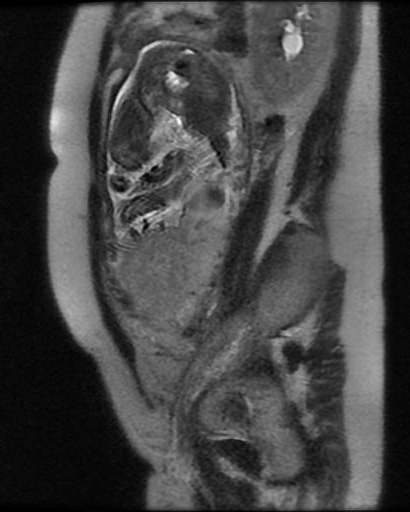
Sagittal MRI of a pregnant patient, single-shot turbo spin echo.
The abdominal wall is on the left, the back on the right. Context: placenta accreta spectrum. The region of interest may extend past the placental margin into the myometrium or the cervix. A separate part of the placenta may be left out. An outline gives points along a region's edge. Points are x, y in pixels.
{"placenta accreta region of interest": "outline (244, 155) (240, 203) (208, 317) (197, 329) (170, 329) (137, 317) (108, 281) (108, 244) (129, 232) (147, 236) (176, 228) (193, 194) (224, 177)"}
The region fills about 6% of the picture. At its thickest the region measures about 50% of its long extent.